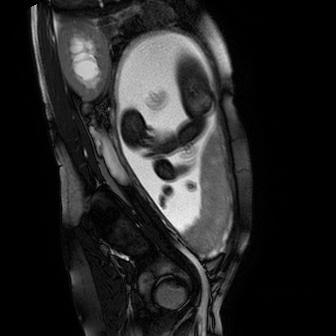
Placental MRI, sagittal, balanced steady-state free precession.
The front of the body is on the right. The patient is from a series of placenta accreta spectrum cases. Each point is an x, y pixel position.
Position of the fetal limb: (192, 81).
Position of the amniotic fluid: (135, 94), (150, 181) and (180, 209).
Position of the placenta: (212, 173).
Position of the hip or thigh muscle: (173, 317).